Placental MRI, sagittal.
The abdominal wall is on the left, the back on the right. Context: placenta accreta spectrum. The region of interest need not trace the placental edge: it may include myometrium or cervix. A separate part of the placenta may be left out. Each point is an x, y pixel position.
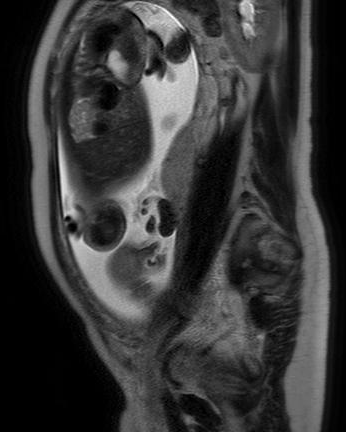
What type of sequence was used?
Single-shot TSE.
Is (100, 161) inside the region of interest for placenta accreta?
No, it is outside.
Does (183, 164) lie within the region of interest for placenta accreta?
Yes, it is inside.